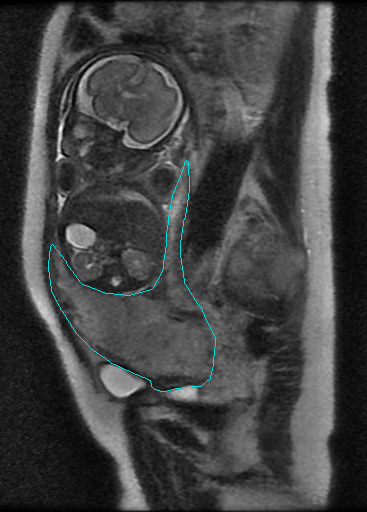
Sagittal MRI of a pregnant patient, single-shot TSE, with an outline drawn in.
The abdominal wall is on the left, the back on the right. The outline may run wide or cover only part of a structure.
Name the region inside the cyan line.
The region of interest for placenta accreta. It takes up about 7% of the picture's area.